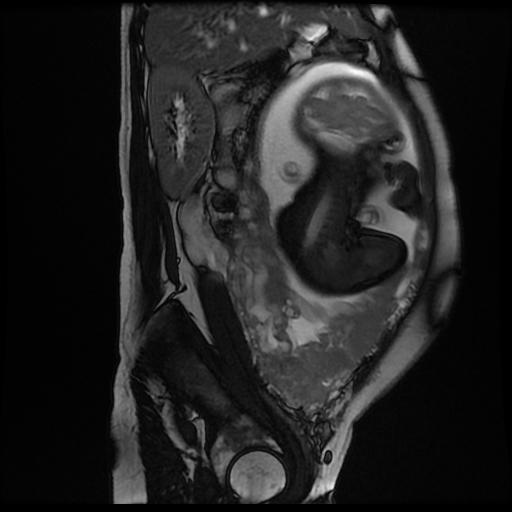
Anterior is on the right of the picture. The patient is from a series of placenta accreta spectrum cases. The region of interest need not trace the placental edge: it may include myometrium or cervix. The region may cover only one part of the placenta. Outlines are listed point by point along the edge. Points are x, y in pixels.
Sagittal MRI of a pregnant patient, balanced steady-state free precession.
Measurements: From top to bottom the region of interest for placenta accreta covers roughly 50% of the picture.
Region of interest for placenta accreta: outline 244,166 230,225 227,282 253,349 256,371 285,404 294,408 300,403 313,413 331,401 391,330 412,283 414,264 410,261 376,296 323,330 317,343 289,351 282,322 283,274 274,234 263,192.